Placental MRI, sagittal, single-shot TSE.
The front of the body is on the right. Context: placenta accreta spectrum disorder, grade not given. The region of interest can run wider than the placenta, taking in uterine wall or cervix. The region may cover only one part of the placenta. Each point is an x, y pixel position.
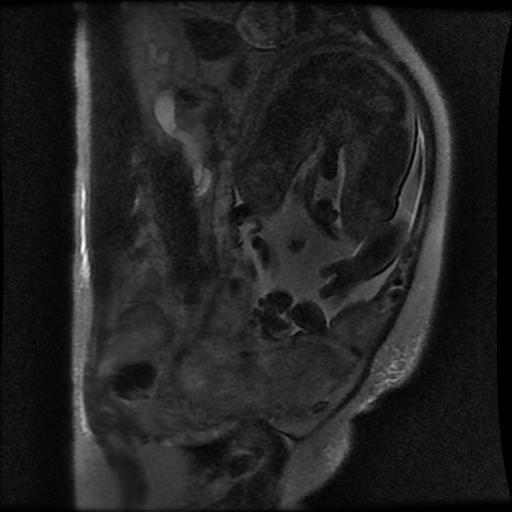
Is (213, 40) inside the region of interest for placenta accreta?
No.
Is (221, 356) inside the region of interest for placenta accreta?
Yes, it lies within the region.
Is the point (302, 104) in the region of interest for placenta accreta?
No, it lies outside the region.